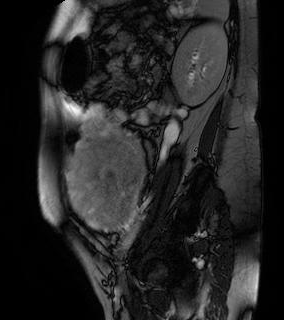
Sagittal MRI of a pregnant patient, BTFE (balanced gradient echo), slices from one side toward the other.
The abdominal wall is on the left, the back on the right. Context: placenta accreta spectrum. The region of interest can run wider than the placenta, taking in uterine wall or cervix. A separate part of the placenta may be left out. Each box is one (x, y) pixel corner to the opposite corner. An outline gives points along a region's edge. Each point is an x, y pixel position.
Image 1: placenta accreta region of interest, box (66, 132) to (143, 229).
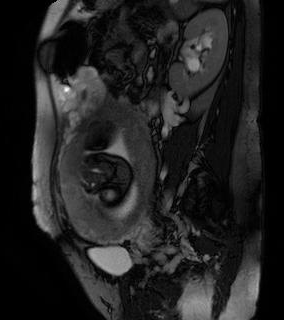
Image 2: region of interest, outline 108,104 133,109 148,122 153,140 154,178 144,213 148,230 144,239 135,245 129,237 118,244 103,245 81,236 73,227 63,201 60,164 64,146 75,136 80,136 83,150 79,159 77,180 86,199 115,222 125,219 135,207 138,195 137,173 118,123 107,116 103,108 103,105.
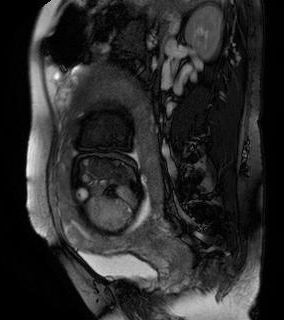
Image 3: region of interest, outline 107,80 127,81 136,85 147,99 153,113 163,215 176,237 190,251 188,260 175,274 164,274 134,253 116,253 107,257 82,251 70,243 62,231 56,202 56,159 65,129 69,197 86,226 106,238 123,238 138,230 150,214 150,186 138,156 132,112 117,99 99,99 81,111 76,109 77,102 89,86.
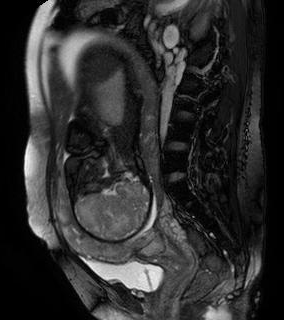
Image 4: region of interest, outline 134,50 153,75 160,95 159,181 169,200 171,213 195,254 194,264 184,270 174,272 139,258 114,263 87,257 77,253 64,239 58,225 52,186 62,158 62,179 68,207 75,225 92,241 101,244 129,243 145,233 155,220 158,212 157,195 142,138 143,86.
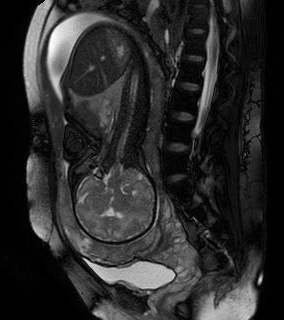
Image 5: region of interest, outline 150,53 162,74 163,98 157,149 160,183 187,231 187,241 196,253 194,264 188,272 176,272 140,257 124,265 103,266 95,263 70,244 59,216 61,176 76,227 86,237 100,244 129,244 144,236 157,223 159,196 146,160 146,133 152,107.
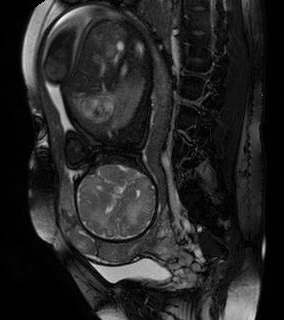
Image 6: region of interest, outline 157,49 166,68 170,92 167,134 159,149 161,166 169,198 175,242 185,250 187,259 173,266 163,265 151,257 120,265 108,265 81,253 66,239 62,232 58,203 64,173 71,194 72,216 77,225 97,242 111,246 126,245 142,239 152,229 158,214 158,191 147,153 154,126 155,56.
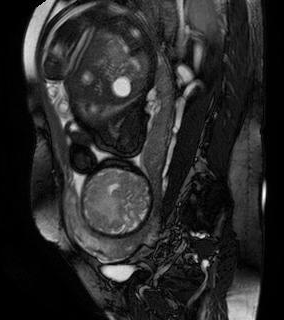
Image 7: region of interest, outline 162,58 172,75 175,108 172,134 161,169 157,232 152,244 141,242 132,255 125,259 114,263 104,262 83,248 69,233 64,207 65,193 69,186 77,202 79,214 92,234 123,240 138,234 149,223 153,213 154,190 146,164 145,149 153,118 161,101 155,81.
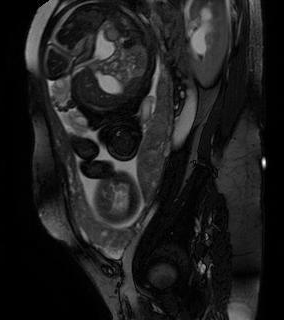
Image 8: region of interest, outline 163,64 170,78 172,96 170,153 165,159 153,200 122,253 118,258 106,257 84,240 78,229 70,200 70,174 74,166 83,196 96,222 106,228 121,231 136,221 144,211 146,201 138,179 137,158 155,110 158,79.
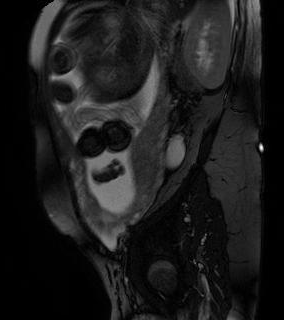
Image 9: region of interest, outline 162,78 168,99 162,181 153,201 138,221 125,223 123,232 116,238 116,249 112,250 105,246 85,221 79,208 72,175 72,158 75,156 85,165 86,192 96,199 97,204 110,214 124,213 134,204 133,144 151,116.
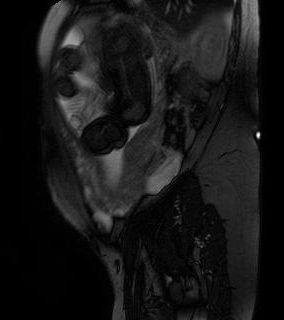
Image 10: region of interest, outline 163,106 163,154 159,167 146,182 131,209 113,215 109,229 97,220 84,195 70,149 72,139 101,163 101,175 107,187 113,189 123,174 124,149 137,133 138,127.
The region is largest on image 3.